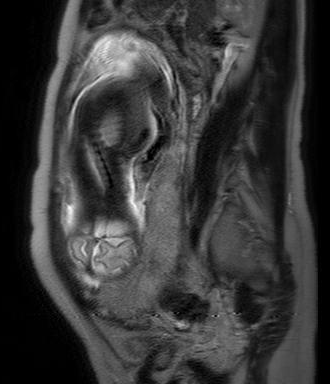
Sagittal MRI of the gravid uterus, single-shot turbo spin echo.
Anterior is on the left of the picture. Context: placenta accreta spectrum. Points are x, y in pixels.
Paraspinal muscle: (268, 116) and (269, 160).
Iliopsoas muscle: (221, 133).
Placenta: (161, 207) and (165, 276).
Fetal brain: (103, 253).